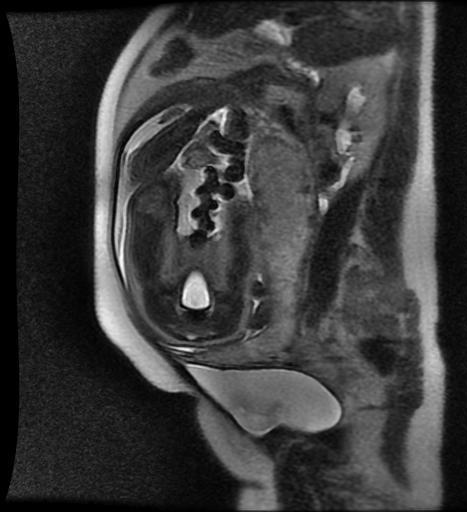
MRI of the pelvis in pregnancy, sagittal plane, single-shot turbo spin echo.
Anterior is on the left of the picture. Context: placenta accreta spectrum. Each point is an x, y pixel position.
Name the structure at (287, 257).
Placenta.
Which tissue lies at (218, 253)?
Fetal trunk.
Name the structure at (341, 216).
Iliopsoas muscle.
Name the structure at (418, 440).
Subcutaneous fat.